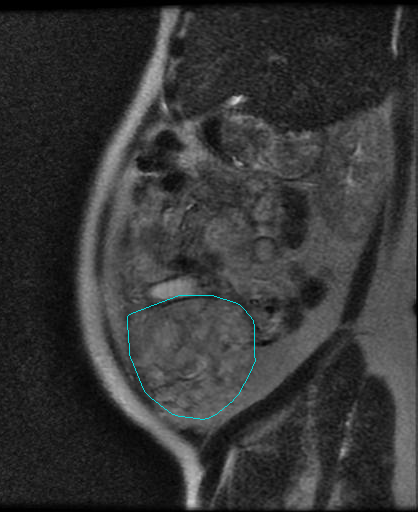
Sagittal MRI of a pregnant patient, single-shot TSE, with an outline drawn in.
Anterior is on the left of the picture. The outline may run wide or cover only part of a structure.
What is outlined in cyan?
The placenta accreta region of interest. It is at most about 85% as thick as it is long. It spans about 25% of the picture's height.